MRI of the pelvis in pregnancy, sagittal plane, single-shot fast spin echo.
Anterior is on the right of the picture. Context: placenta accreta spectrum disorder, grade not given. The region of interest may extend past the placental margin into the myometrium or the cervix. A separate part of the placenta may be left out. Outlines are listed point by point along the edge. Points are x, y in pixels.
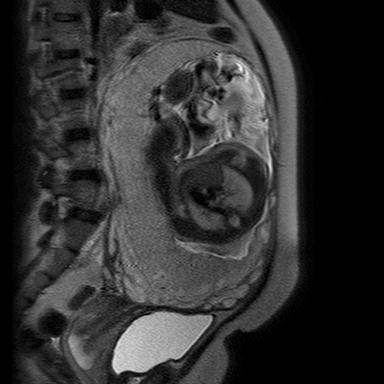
From top to bottom the region of interest for placenta accreta covers roughly 85% of the picture.
{"region of interest for placenta accreta": "outline 198,37 142,52 120,67 105,90 99,128 114,203 108,230 109,289 71,320 66,349 76,372 99,361 118,328 137,311 170,306 196,313 235,306 262,281 272,251 275,216 271,212 243,257 194,254 176,244 147,190 142,158 146,113 158,82 181,64 216,51 219,45"}